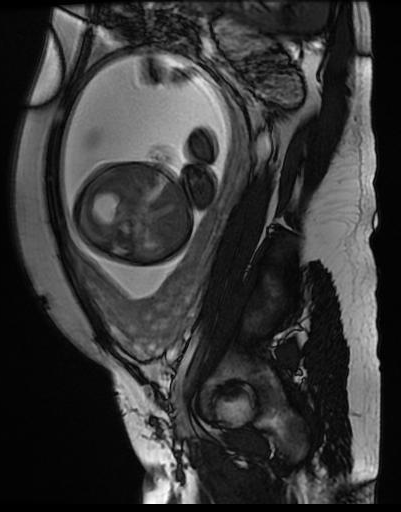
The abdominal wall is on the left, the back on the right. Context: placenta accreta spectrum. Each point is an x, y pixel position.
Sagittal MRI of the gravid uterus, balanced steady-state free precession.
Position of the maternal bowel: (163, 35).
Position of the amniotic fluid: (117, 102) and (79, 160).
Position of the paraspinal muscle: (319, 135).
Position of the fetal trunk: (125, 179).
Position of the subcutaneous fat: (332, 231).
Position of the hip bone: (278, 256).
Position of the gluteal muscle: (325, 355).